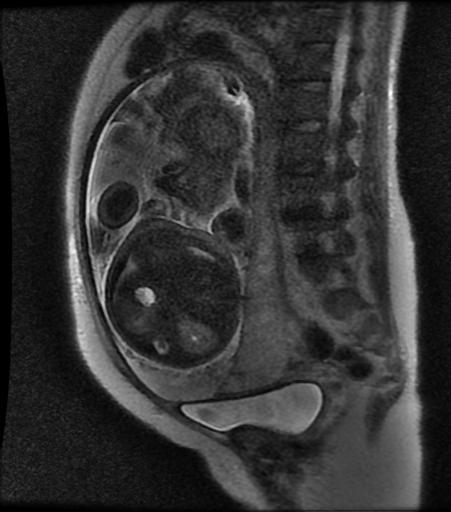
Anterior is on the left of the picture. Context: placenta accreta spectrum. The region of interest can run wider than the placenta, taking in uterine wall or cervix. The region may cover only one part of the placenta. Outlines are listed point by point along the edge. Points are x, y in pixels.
Placental MRI, sagittal, single-shot turbo spin echo.
Placenta accreta region of interest: outline (260, 90) (264, 90) (269, 116) (269, 182) (284, 297) (294, 311) (306, 361) (294, 380) (242, 396) (215, 397) (234, 369) (244, 321) (256, 236) (255, 104).
- From top to bottom the region covers roughly 60% of the picture.